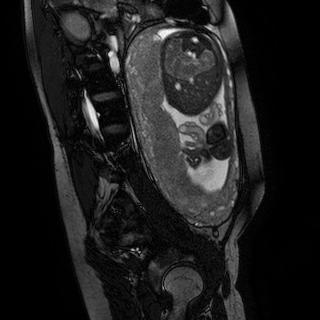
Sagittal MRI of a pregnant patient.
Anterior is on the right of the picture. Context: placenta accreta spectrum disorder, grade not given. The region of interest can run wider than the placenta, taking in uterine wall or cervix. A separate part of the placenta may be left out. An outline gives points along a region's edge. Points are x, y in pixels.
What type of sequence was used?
Balanced turbo field echo.
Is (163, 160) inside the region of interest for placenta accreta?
Yes.
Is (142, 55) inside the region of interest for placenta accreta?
Yes, it is inside.
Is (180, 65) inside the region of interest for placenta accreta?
No, it lies outside the region.
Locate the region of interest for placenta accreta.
Region of interest for placenta accreta: outline 157,24 137,34 123,61 130,116 149,174 163,198 188,222 201,227 217,225 231,209 229,197 216,190 198,192 191,184 180,157 174,123 160,108.